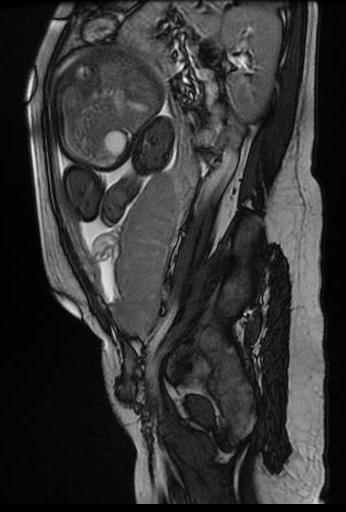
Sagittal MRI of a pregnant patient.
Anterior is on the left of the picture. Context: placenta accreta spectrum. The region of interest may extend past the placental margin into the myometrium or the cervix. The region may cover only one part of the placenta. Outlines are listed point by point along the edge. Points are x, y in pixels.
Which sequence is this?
Balanced turbo field echo.
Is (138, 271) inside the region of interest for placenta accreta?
Yes, it is inside.
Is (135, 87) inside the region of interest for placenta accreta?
No, it is outside.
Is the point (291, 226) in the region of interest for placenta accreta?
No, it lies outside the region.
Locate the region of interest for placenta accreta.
Region of interest for placenta accreta: outline 172,170 194,172 195,189 166,268 160,315 150,336 132,339 117,327 108,306 121,298 116,275 121,230 150,180.